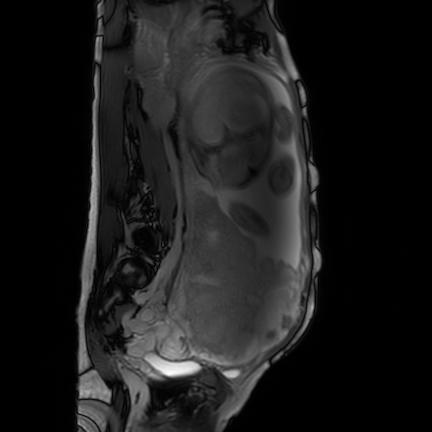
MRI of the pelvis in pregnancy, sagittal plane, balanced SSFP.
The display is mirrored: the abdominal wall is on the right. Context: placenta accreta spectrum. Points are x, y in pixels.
Iliopsoas muscle: (153, 152).
Amniotic fluid: (294, 252).
Placenta: (254, 279).
Subcutaneous fat: (98, 391).